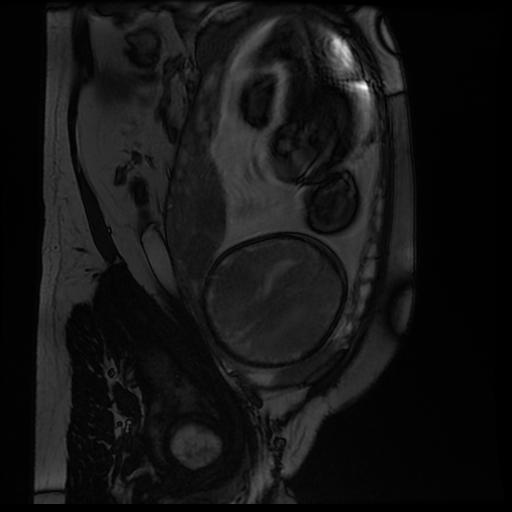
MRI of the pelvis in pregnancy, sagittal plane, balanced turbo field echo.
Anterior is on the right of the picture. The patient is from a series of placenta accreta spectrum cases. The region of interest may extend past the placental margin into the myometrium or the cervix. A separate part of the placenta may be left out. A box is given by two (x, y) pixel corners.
At its thickest the placenta accreta region of interest measures about 45% of its long extent. It takes up about 2% of the picture's area.
Placenta accreta region of interest: box (164, 147)-(223, 279).